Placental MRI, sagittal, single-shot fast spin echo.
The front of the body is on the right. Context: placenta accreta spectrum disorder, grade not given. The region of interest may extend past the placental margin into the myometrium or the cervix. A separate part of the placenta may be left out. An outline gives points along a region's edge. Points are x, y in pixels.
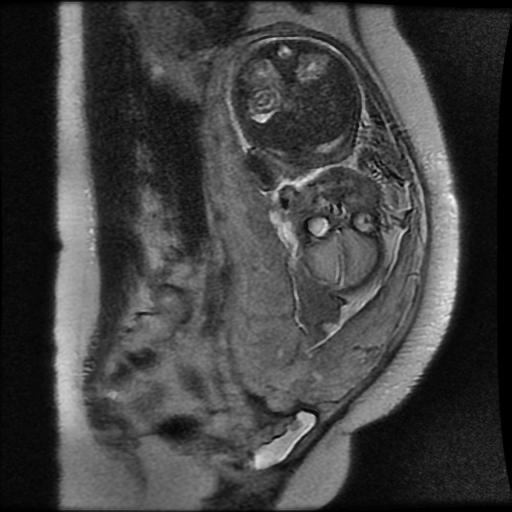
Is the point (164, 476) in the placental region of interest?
No.
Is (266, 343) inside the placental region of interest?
Yes.
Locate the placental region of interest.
Placental region of interest: outline (216, 52) (209, 88) (208, 135) (210, 177) (228, 264) (219, 321) (221, 368) (237, 439) (254, 452) (284, 428) (297, 425) (294, 416) (302, 404) (337, 397) (375, 366) (415, 289) (422, 262) (421, 215) (411, 191) (409, 225) (397, 266) (376, 301) (330, 343) (315, 352) (305, 348) (293, 316) (282, 251) (262, 200) (242, 168) (224, 113).